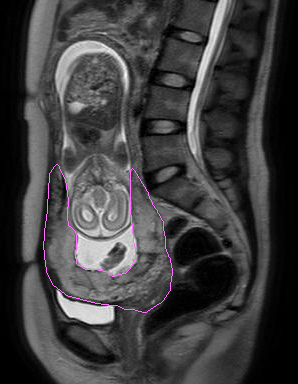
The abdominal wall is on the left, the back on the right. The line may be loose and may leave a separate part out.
Sagittal MRI of the gravid uterus, single-shot fast spin echo, with an outline drawn in.
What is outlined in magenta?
The region of interest for placenta accreta. It spans about 40% of the picture's height. It fills about 7% of the picture.